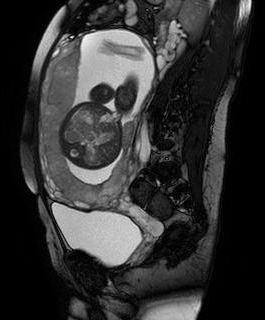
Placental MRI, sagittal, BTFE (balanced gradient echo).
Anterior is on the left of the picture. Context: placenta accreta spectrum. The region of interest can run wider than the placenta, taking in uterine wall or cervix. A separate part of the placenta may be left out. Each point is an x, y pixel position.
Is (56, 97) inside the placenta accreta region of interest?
Yes, it is inside.
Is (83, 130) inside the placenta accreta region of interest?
No.